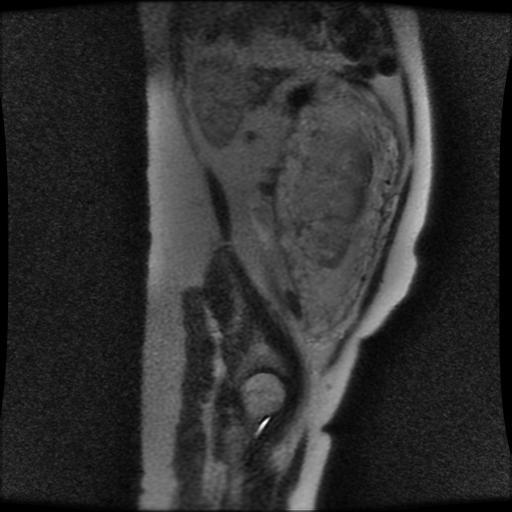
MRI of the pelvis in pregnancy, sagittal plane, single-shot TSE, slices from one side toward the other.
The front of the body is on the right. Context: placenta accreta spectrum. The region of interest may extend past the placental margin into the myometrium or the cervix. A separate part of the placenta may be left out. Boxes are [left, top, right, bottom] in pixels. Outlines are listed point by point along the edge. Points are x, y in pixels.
Image 1: placenta accreta region of interest, box [273, 75, 402, 333].
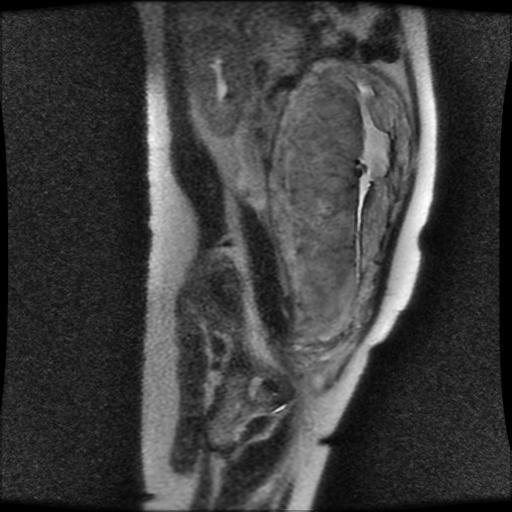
Image 2: region of interest, box [269, 58, 412, 348].
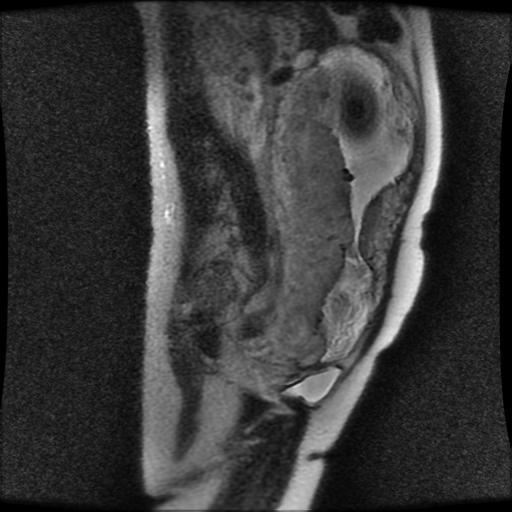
Image 3: region of interest, outline 320,66 307,66 274,126 280,277 255,342 259,372 310,372 325,352 317,322 352,227 338,143 316,121 325,88.
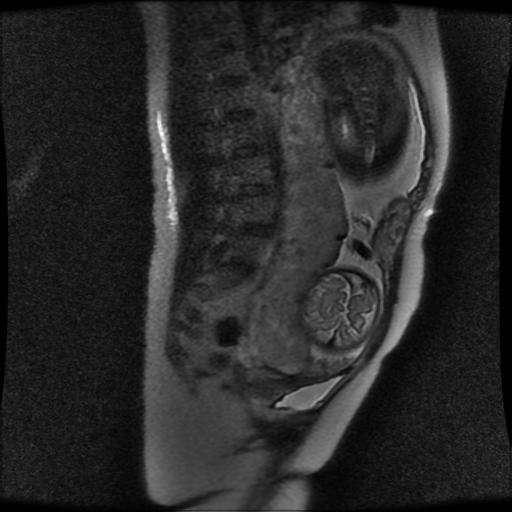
Image 4: region of interest, outline 295,74 276,119 282,192 279,240 252,291 236,356 244,391 254,398 296,389 324,374 307,361 308,348 293,315 302,287 318,265 328,262 347,227 313,102.
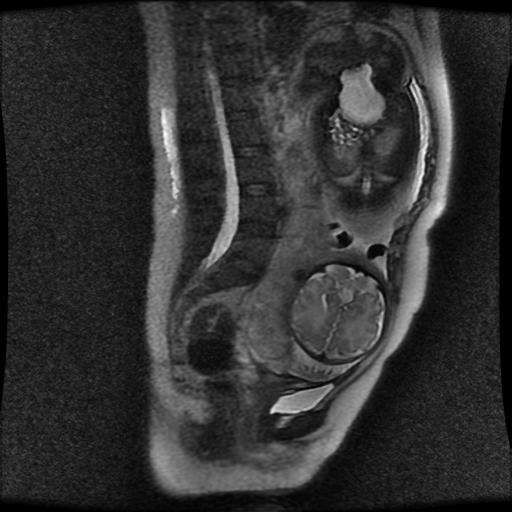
Image 5: region of interest, outline 276,101 275,154 287,213 267,271 239,303 239,349 230,367 234,378 251,393 278,390 303,378 287,372 288,341 281,313 297,281 291,273 310,259 326,238 314,176.
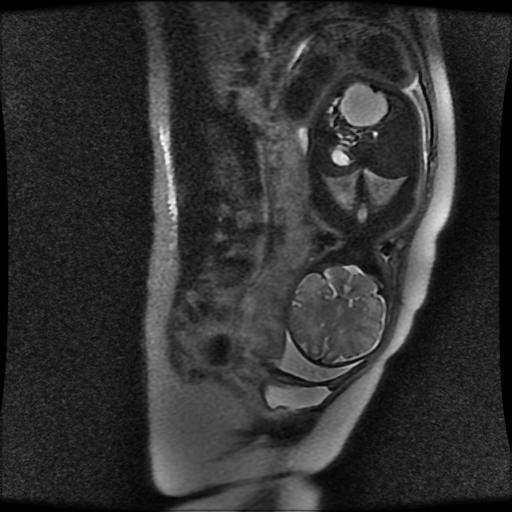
Image 6: region of interest, outline 273,115 263,121 271,196 267,259 236,308 235,365 240,378 254,382 271,378 280,361 285,290 300,269 312,227 300,155 287,125.
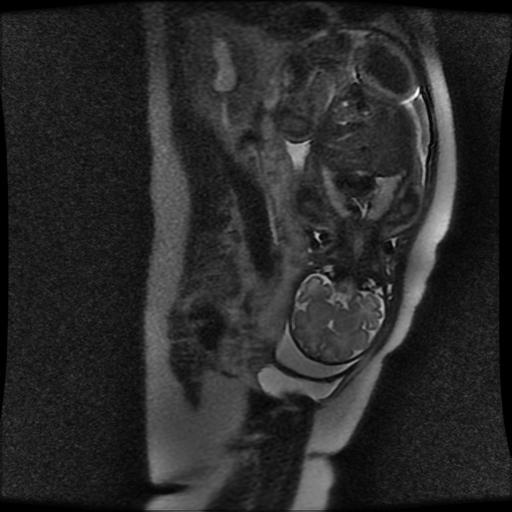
Image 7: region of interest, outline 262,108 260,152 275,201 279,230 279,269 273,281 261,287 252,297 252,316 257,337 267,349 283,327 289,289 305,265 306,258 302,239 286,204 285,183 289,170 289,156 272,121.
The region is largest on image 2.